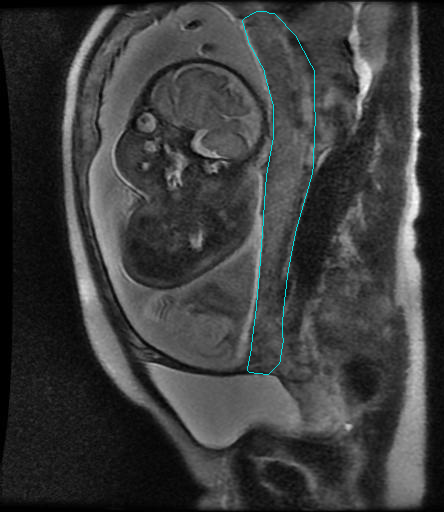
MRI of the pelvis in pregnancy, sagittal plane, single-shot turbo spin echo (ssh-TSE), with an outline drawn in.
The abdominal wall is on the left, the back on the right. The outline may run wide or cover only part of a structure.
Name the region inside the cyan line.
The placenta accreta region of interest. It fills about 5% of the picture. It spans about 70% of the picture's height.